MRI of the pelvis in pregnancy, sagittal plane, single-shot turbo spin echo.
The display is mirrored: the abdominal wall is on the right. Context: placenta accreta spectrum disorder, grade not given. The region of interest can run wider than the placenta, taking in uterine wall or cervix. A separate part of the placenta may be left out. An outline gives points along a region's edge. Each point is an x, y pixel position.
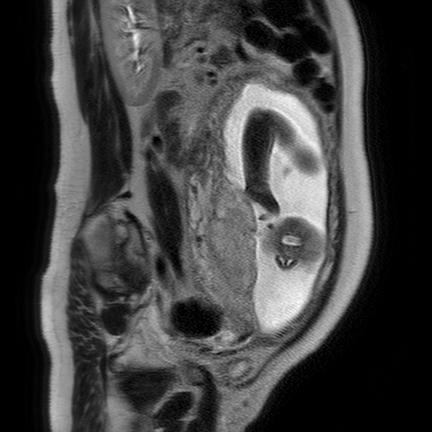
Measurements: From top to bottom the placenta accreta region of interest covers roughly 35% of the picture. At its thickest the region measures about 40% of its long extent.
Position of the placenta accreta region of interest: outline 210,175 193,175 189,182 189,238 194,275 208,297 230,319 255,330 249,296 253,281 252,211 243,193 229,179.